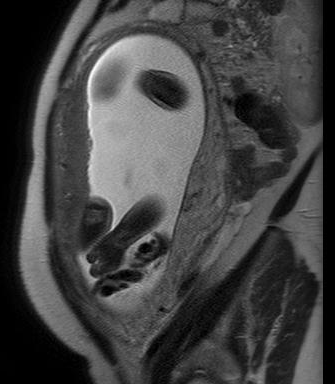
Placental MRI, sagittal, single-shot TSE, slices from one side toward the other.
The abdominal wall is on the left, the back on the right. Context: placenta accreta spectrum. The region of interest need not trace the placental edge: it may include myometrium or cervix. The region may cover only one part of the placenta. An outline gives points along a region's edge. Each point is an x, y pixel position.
Image 1: placenta accreta region of interest, outline 209,127 226,151 231,165 231,189 223,221 206,240 184,278 168,295 160,297 188,177.
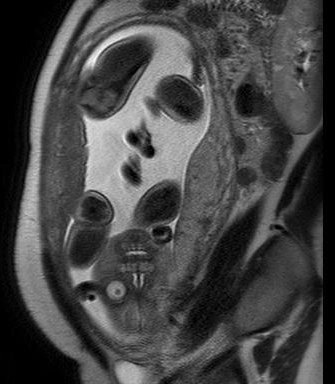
Image 2: region of interest, outline 223,105 235,166 232,193 221,227 194,275 181,280 174,253 186,199 186,172.
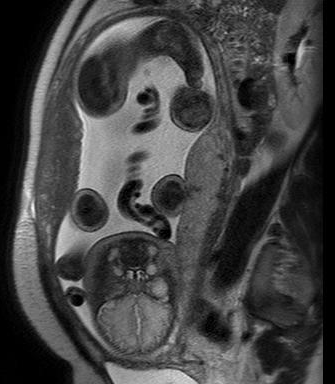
Image 3: region of interest, outline 216,122 231,122 234,160 231,191 190,318 191,327 203,338 200,354 174,366 159,363 178,339 182,271 177,233 190,188 190,149.
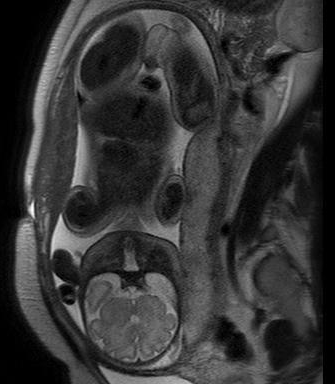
Image 4: region of interest, outline 226,123 229,179 217,238 226,303 207,339 207,350 223,362 241,366 249,376 208,383 180,370 188,285 182,241 189,190 183,164 193,134.
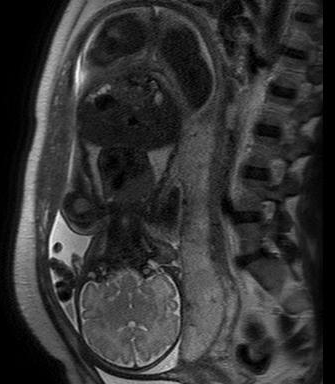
Image 5: region of interest, outline 222,104 216,212 219,240 237,288 226,353 248,381 196,381 176,375 185,335 183,135 197,117.
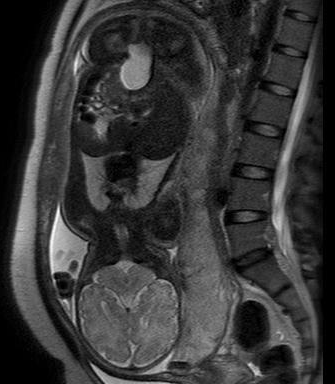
Image 6: region of interest, outline 220,111 226,116 226,141 215,195 225,255 241,292 233,311 228,355 240,358 250,372 238,380 199,379 169,371 183,317 180,246 189,210 183,170 205,125.
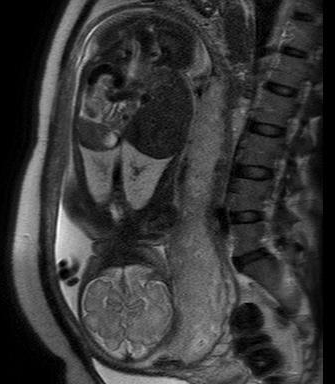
Image 7: region of interest, outline 215,75 228,79 231,116 217,222 236,281 236,298 227,314 229,345 230,353 244,360 249,370 237,379 195,380 168,376 159,366 170,355 183,324 169,258 181,222 187,156 202,100.
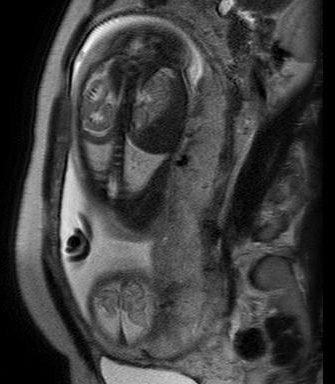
Image 8: region of interest, outline 214,66 224,80 231,109 228,175 214,232 220,326 229,374 211,379 149,366 132,356 166,328 169,290 153,250 166,232 178,162.
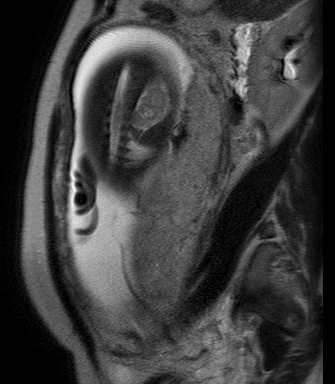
Image 9: region of interest, outline 199,65 217,74 224,103 223,178 180,305 166,319 138,289 135,230 152,181 175,160 188,134 191,89.
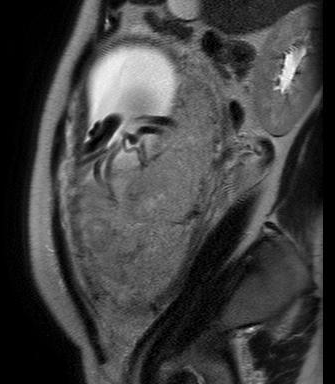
Image 10: region of interest, outline 187,60 212,70 220,103 220,143 209,210 185,262 158,300 126,308 92,290 71,259 59,207 58,167 66,156 75,181 93,185 116,204 152,166 175,124.
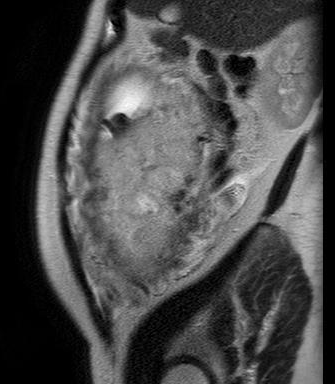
Image 11: region of interest, outline 187,87 201,92 210,128 196,214 159,278 136,290 109,279 79,249 70,164 81,136 96,132 116,139 138,130 165,97.